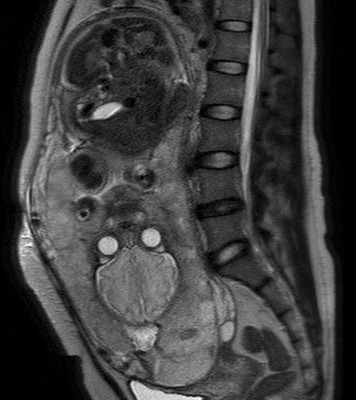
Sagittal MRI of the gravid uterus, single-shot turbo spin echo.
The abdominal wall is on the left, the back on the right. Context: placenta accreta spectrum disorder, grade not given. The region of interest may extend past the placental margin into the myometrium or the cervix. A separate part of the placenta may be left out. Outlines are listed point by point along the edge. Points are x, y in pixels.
The placental region of interest takes up about 15% of the picture's area.
Placental region of interest: outline 190,118 184,179 196,235 206,269 224,285 233,300 229,348 234,356 253,360 260,368 257,379 245,395 226,397 158,387 111,364 87,337 37,238 31,215 33,176 42,164 59,153 67,162 71,208 86,281 130,347 140,355 150,355 157,345 163,323 182,295 183,280 183,265 153,163 159,146 179,123.